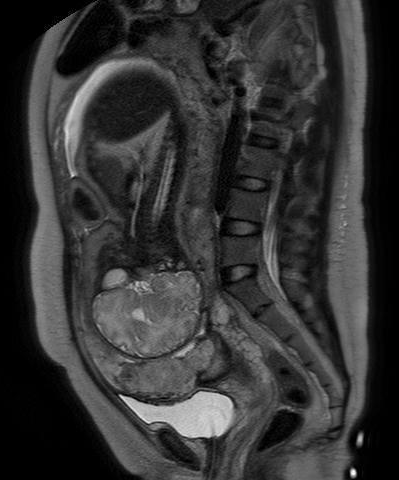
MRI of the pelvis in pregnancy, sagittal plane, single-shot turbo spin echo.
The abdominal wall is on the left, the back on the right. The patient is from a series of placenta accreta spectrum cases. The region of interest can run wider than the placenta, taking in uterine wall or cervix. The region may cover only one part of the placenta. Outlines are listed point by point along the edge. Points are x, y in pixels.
Position of the region of interest for placenta accreta: outline (186, 67) (203, 86) (220, 124) (210, 205) (219, 289) (266, 369) (266, 397) (238, 408) (226, 395) (206, 390) (168, 405) (127, 396) (101, 376) (78, 329) (80, 277) (86, 322) (114, 356) (137, 363) (180, 358) (207, 327) (208, 286) (184, 225) (196, 150) (195, 118) (179, 77).
From top to bottom the region covers roughly 70% of the picture.